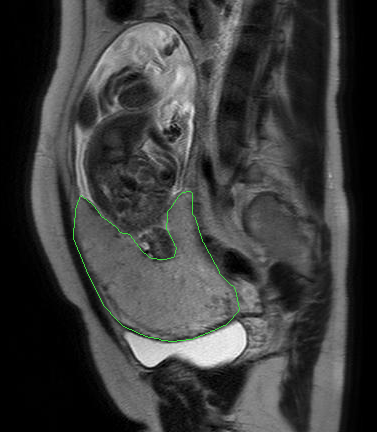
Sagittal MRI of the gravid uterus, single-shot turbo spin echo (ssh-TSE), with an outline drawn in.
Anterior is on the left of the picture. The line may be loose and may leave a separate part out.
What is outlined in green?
The region of interest for placenta accreta. From top to bottom the region covers roughly 35% of the picture. It fills about 8% of the picture.